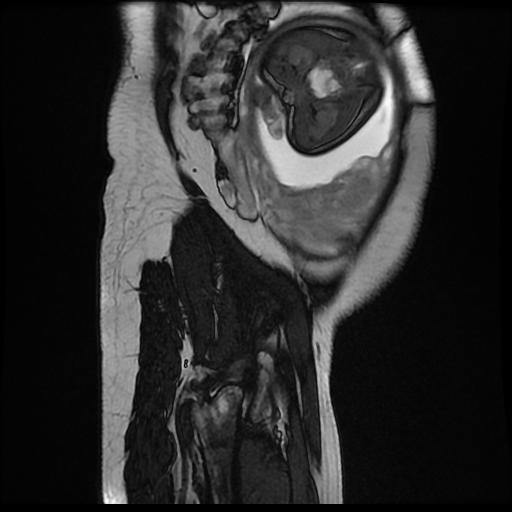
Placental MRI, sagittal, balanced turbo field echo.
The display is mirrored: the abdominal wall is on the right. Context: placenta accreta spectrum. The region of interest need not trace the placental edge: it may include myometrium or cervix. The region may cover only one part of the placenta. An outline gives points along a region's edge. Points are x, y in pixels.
The region of interest for placenta accreta spans about 30% of the picture's height.
Position of the region of interest for placenta accreta: outline (247, 112) (242, 114) (243, 145) (264, 219) (278, 234) (308, 252) (343, 249) (380, 198) (394, 160) (393, 142) (381, 158) (355, 165) (330, 184) (291, 192) (277, 181).